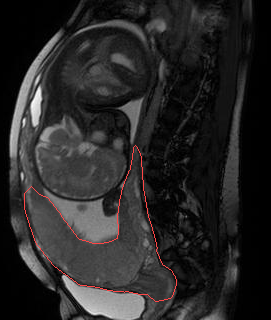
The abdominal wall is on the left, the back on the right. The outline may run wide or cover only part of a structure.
Sagittal MRI of the gravid uterus, BTFE (balanced gradient echo), with an outline drawn in.
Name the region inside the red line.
The placenta accreta region of interest. It fills about 10% of the picture. It spans about 50% of the picture's height.